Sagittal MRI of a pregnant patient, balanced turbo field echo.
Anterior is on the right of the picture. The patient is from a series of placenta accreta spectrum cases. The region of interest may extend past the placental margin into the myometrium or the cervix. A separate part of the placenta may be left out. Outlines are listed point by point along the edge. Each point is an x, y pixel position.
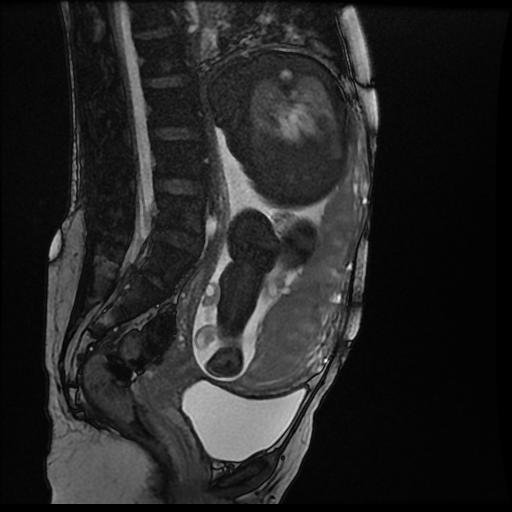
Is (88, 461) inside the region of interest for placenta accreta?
No.
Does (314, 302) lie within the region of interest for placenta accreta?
Yes.
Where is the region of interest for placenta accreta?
Region of interest for placenta accreta: outline (356, 139) (349, 168) (325, 214) (320, 247) (306, 274) (273, 308) (244, 375) (230, 382) (211, 380) (199, 370) (183, 341) (179, 342) (131, 386) (147, 409) (180, 404) (189, 385) (202, 381) (242, 397) (280, 394) (306, 383) (325, 363) (364, 205) (365, 170).